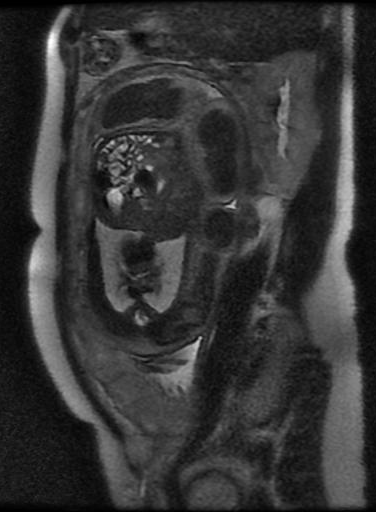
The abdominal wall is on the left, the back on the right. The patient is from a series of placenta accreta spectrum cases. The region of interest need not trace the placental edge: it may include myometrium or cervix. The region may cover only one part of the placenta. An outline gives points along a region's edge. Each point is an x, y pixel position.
Placental MRI, sagittal, single-shot TSE.
Position of the placental region of interest: outline 83,106 85,176 78,244 84,286 108,350 118,361 132,375 169,395 195,400 188,420 162,431 139,422 100,382 78,336 69,240 68,190 74,133.
From top to bottom the region covers roughly 65% of the picture. At its thickest the region measures about 10% of its long extent.